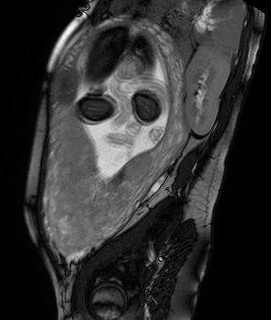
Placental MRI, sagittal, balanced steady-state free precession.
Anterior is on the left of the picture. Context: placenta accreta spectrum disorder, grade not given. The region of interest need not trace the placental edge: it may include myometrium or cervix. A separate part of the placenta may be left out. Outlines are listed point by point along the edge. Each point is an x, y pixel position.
At its thickest the placenta accreta region of interest measures about 45% of its long extent. It takes up about 11% of the picture's area.
Position of the placenta accreta region of interest: outline (66, 103) (75, 108) (95, 171) (102, 180) (108, 181) (131, 158) (151, 151) (151, 182) (138, 209) (93, 255) (81, 261) (62, 254) (51, 239) (46, 219) (51, 128) (58, 108).